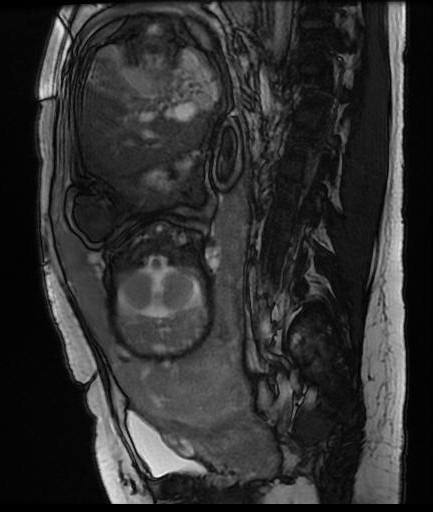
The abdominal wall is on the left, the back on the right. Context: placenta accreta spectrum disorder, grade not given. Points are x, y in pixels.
Placental MRI, sagittal, balanced steady-state free precession.
Position of the fetal trunk: (192, 83).
Position of the fetal limb: (92, 216).
Position of the subcutaneous fat: (380, 344).
Position of the placenta: (129, 375).